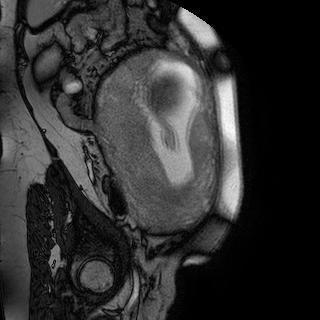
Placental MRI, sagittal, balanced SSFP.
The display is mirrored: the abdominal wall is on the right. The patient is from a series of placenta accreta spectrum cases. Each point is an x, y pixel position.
Maternal bowel: (157, 24).
Fetal limb: (157, 95).
Placenta: (115, 114).
Umbilical cord: (168, 137).
Gluteal muscle: (38, 204) and (38, 259).
Subcutaneous fat: (18, 232).
Femoral head: (82, 294).